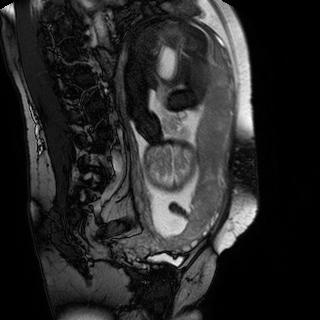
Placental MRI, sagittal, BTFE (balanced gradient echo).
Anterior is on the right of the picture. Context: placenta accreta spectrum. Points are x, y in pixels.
{"maternal bowel": "(107, 61)", "fetal limb": "(136, 78) and (136, 109)", "fetal brain": "(179, 168)", "rectum or sigmoid colon": "(121, 204)", "amniotic fluid": "(167, 222)", "placenta": "(191, 235)"}